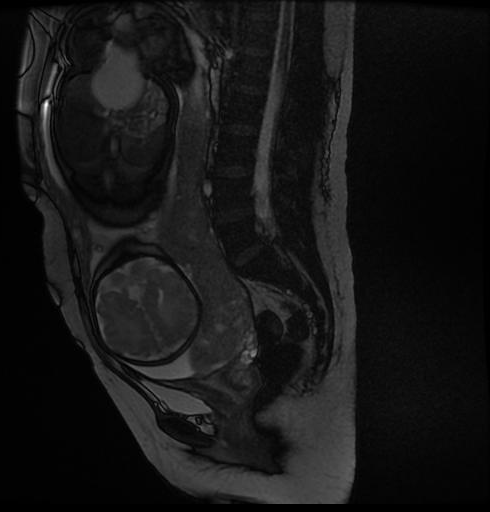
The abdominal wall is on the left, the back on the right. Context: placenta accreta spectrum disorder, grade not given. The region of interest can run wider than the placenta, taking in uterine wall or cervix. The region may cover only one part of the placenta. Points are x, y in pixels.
Placental MRI, sagittal, balanced steady-state free precession.
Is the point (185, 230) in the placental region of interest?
Yes.
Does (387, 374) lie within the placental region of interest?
No.